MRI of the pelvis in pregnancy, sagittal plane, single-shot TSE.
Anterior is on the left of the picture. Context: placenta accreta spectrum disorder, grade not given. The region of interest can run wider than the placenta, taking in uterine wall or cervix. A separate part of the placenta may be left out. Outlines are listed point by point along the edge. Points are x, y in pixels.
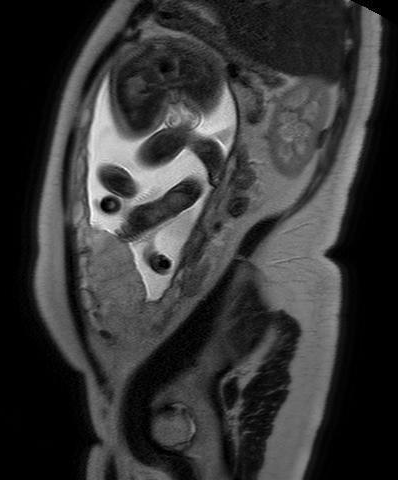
Placental region of interest: outline 85,228 106,231 128,247 145,304 159,304 182,273 169,319 150,343 126,346 93,330 77,275 76,233.
The region spans about 25% of the picture's height.